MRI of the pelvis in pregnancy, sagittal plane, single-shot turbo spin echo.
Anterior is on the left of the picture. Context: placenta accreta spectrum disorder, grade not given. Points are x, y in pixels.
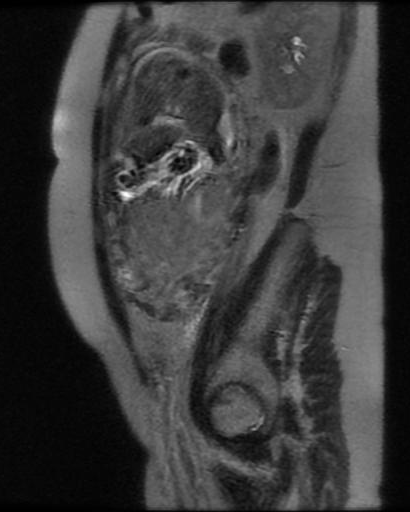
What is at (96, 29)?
Subcutaneous fat.
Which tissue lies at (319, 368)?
Gluteal muscle.
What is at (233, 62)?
Maternal bowel.
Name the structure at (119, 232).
Placenta.
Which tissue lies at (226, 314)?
Iliopsoas muscle.